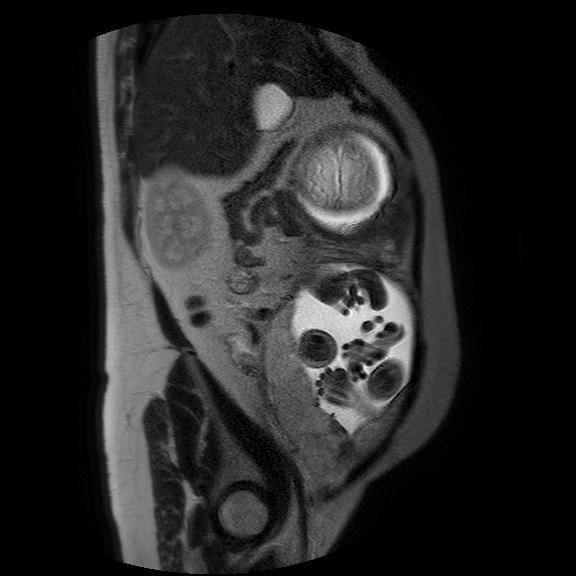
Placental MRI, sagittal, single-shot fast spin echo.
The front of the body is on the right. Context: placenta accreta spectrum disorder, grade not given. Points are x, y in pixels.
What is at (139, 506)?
Subcutaneous fat.
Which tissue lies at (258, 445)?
Iliopsoas muscle.
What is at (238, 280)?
Maternal bowel.
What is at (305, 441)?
Placenta.
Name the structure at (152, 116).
Maternal liver.